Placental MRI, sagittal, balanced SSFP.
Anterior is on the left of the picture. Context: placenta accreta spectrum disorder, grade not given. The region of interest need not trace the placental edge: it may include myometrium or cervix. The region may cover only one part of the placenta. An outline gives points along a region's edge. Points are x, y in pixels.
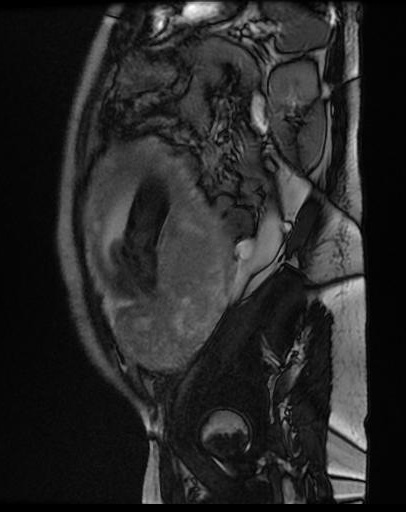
The placental region of interest is at most about 35% as thick as it is long. It takes up about 6% of the picture's area.
Placental region of interest: outline 184,172 219,223 233,258 232,288 189,355 169,369 151,366 125,347 116,316 148,301 161,284 159,256.